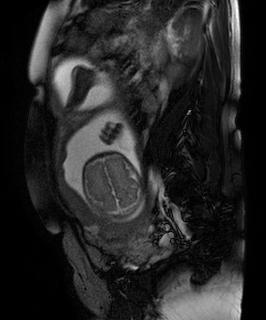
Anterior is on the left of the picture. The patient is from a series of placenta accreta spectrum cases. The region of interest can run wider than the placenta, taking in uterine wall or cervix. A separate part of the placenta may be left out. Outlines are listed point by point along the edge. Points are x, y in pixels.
Placental MRI, sagittal, balanced turbo field echo.
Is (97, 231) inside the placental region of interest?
Yes, it lies within the region.
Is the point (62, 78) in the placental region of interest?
No.
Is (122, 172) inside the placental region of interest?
No, it is outside.
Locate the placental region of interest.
Placental region of interest: outline (64, 153) (61, 167) (66, 184) (81, 197) (96, 217) (117, 223) (136, 219) (145, 214) (149, 200) (150, 221) (153, 225) (148, 229) (147, 236) (154, 248) (142, 263) (125, 262) (121, 253) (114, 255) (95, 247) (84, 238) (80, 221) (58, 196) (56, 170).